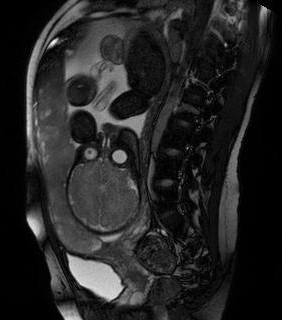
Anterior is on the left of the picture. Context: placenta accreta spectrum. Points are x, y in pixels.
Sagittal MRI of the gravid uterus, BTFE (balanced gradient echo).
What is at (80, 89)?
Fetal limb.
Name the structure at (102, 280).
Maternal bladder.
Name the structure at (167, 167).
Maternal vertebral body.